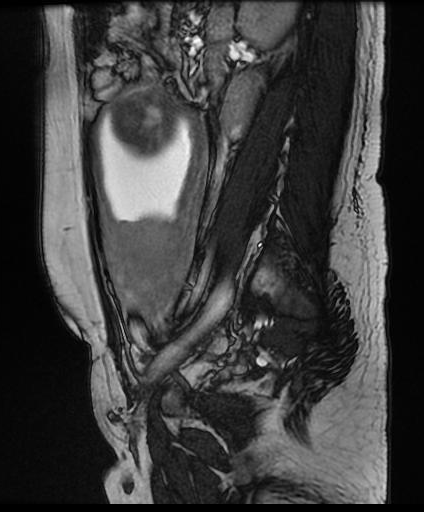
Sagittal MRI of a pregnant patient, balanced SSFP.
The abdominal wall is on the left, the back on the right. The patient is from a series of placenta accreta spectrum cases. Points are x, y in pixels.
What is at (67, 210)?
Subcutaneous fat.
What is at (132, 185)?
Amniotic fluid.
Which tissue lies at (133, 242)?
Placenta.
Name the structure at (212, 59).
Maternal bowel.
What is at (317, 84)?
Paraspinal muscle.